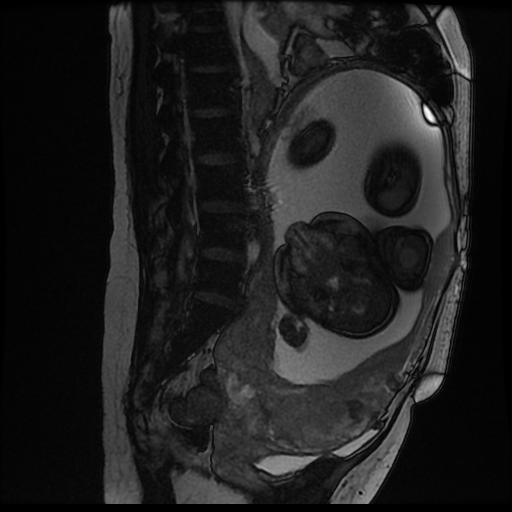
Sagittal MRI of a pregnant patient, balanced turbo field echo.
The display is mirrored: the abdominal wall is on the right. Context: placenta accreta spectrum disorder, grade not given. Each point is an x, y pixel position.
Position of the amniotic fluid: (358, 104), (336, 180) and (428, 213).
Position of the maternal vertebral body: (215, 183).
Position of the placenta: (249, 337) and (335, 408).